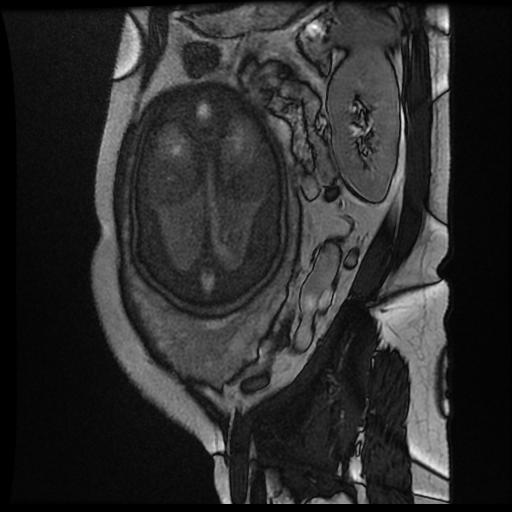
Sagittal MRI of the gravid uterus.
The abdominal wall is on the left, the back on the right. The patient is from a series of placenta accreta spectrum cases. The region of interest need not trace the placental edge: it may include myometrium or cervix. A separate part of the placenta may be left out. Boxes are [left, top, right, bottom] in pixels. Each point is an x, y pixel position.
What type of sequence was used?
BTFE (balanced gradient echo).
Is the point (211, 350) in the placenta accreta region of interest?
Yes, it is inside.
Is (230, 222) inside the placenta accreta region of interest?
No, it lies outside the region.
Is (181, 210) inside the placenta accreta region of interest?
No, it is outside.
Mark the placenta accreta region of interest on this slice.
Placenta accreta region of interest: box [160, 304, 268, 387].